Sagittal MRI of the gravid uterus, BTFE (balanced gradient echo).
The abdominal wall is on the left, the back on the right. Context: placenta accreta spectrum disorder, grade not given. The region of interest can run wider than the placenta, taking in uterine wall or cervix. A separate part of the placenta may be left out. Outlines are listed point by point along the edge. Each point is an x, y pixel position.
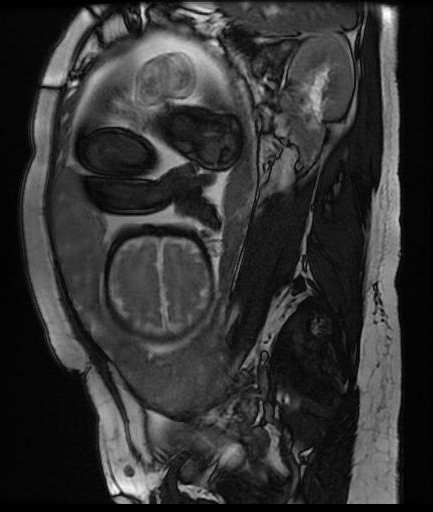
Placenta accreta region of interest: outline (246, 161) (246, 236) (224, 308) (220, 394) (207, 407) (185, 416) (150, 409) (122, 383) (113, 359) (92, 338) (70, 301) (52, 219) (59, 172) (70, 168) (100, 227) (97, 262) (91, 273) (97, 312) (142, 345) (158, 354) (170, 354) (180, 352) (202, 333) (215, 304) (229, 234) (228, 188) (234, 170).
Measurements: From top to bottom the region covers roughly 50% of the picture. It takes up about 7% of the picture's area.